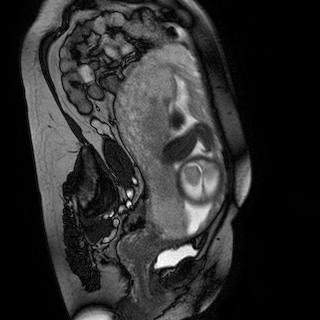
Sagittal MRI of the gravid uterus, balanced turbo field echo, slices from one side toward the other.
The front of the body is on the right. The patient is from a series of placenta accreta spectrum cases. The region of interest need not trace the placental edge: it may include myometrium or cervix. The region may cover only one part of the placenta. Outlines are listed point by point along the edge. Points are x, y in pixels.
Image 1: placenta accreta region of interest, outline 155,50 130,70 114,100 122,141 143,176 146,191 142,226 122,236 117,244 123,263 130,267 145,262 158,249 177,244 185,234 184,206 175,173 162,165 159,157 166,140 166,108 176,85 168,64.
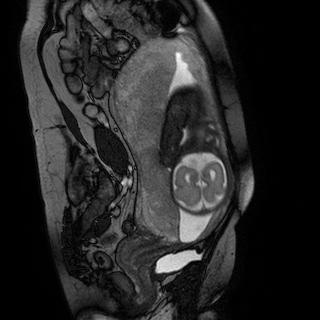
Image 2: region of interest, outline 155,37 124,62 108,101 137,168 137,230 119,244 116,260 122,270 132,272 143,262 181,246 179,211 171,200 168,171 157,157 174,51.
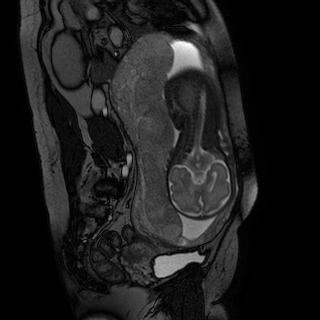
Image 3: region of interest, outline 149,35 143,35 118,65 110,84 110,103 136,155 137,187 132,206 136,230 148,241 186,248 179,234 177,212 164,189 172,131 161,88 171,63 171,49.
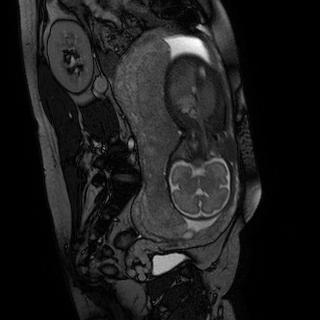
Image 4: region of interest, outline 147,29 117,63 112,80 112,91 135,139 143,178 132,203 132,221 148,241 177,248 198,245 168,202 162,182 162,164 176,139 176,128 161,102 169,48.
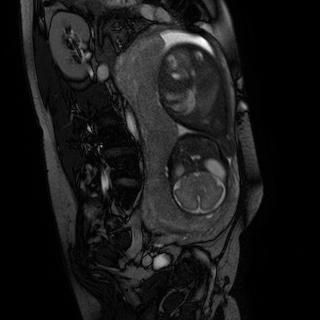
Image 5: region of interest, outline 151,24 114,59 115,86 130,107 141,144 143,221 154,240 161,243 207,241 214,234 209,223 183,215 168,194 165,166 176,129 155,98 162,38.
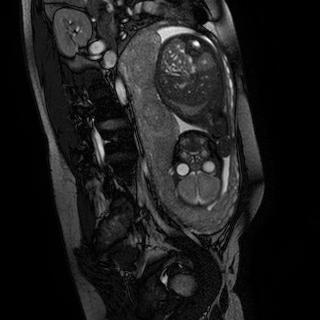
Image 6: region of interest, outline 150,25 138,29 130,37 119,59 118,71 126,84 142,147 150,165 152,186 158,203 169,220 199,233 217,232 226,222 221,213 207,213 203,209 182,205 168,174 169,155 175,142 177,126 151,89 151,71 159,40.
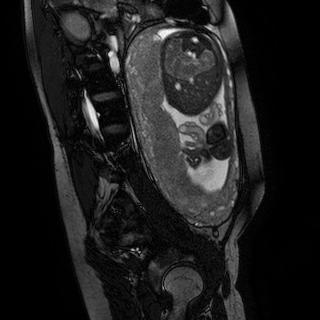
Image 7: region of interest, outline 157,24 137,34 123,61 130,116 149,174 163,198 188,222 201,227 217,225 231,209 229,197 216,190 198,192 191,184 180,157 174,123 160,108.
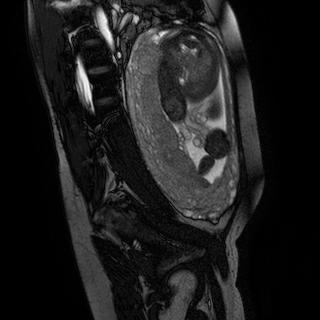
Image 8: region of interest, outline 151,30 139,35 126,69 127,108 133,135 149,171 175,208 189,216 215,218 225,211 237,193 230,164 226,165 222,178 214,185 209,184 207,178 197,174 187,155 176,147 172,126 161,113 156,100 157,42 155,33.
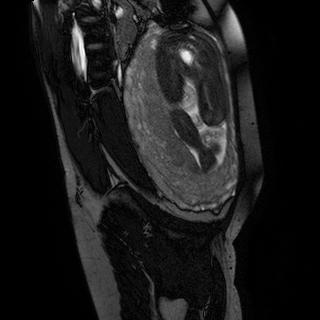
Image 9: region of interest, outline 155,31 142,37 124,76 127,122 150,181 160,193 183,210 211,210 229,199 236,188 236,145 233,140 223,167 208,176 199,171 189,151 171,132 169,114 160,100 154,76.
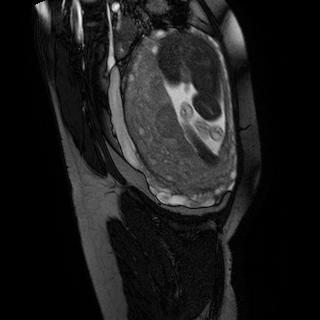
Image 10: region of interest, outline 143,34 133,48 121,83 127,127 141,158 158,180 184,195 229,184 227,139 214,166 194,152 176,119.
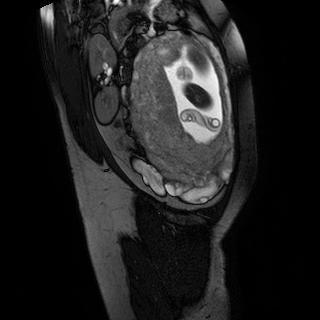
Image 11: region of interest, outline 178,30 150,38 134,61 132,127 161,175 170,182 195,186 216,172 223,157 224,131 210,145 203,145 196,144 181,128 161,69 173,61 189,38.